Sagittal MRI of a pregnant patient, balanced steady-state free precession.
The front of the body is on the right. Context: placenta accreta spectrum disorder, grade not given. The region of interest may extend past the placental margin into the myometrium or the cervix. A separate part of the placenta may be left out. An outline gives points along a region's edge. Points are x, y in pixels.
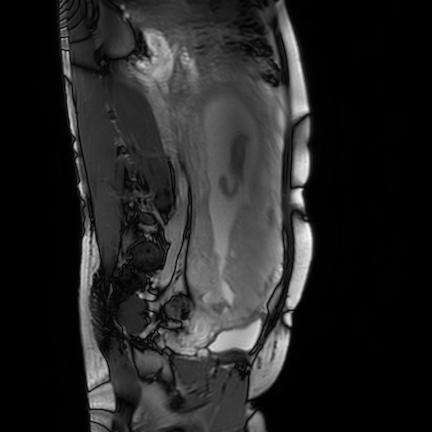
Position of the region of interest for placenta accreta: outline (265, 158) (250, 201) (241, 207) (232, 222) (226, 278) (237, 292) (235, 307) (226, 304) (219, 291) (206, 206) (207, 183) (201, 173) (193, 172) (185, 268) (193, 300) (188, 324) (193, 337) (204, 345) (218, 330) (236, 326) (262, 311) (281, 278) (279, 180).
- From top to bottom the region covers roughly 45% of the picture.
- It takes up about 6% of the picture's area.